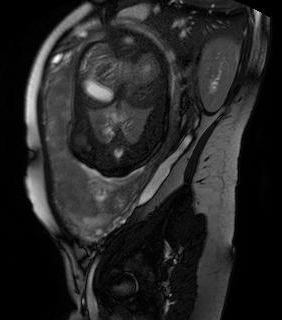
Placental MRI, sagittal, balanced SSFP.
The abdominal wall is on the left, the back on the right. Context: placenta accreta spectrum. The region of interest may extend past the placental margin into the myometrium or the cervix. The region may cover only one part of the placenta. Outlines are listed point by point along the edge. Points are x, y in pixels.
Position of the region of interest for placenta accreta: outline (64, 63) (71, 63) (64, 113) (65, 150) (68, 161) (88, 179) (90, 197) (101, 202) (126, 184) (146, 174) (148, 178) (125, 220) (95, 241) (84, 242) (65, 227) (52, 196) (41, 124) (42, 98) (48, 73).
- The region fills about 7% of the picture.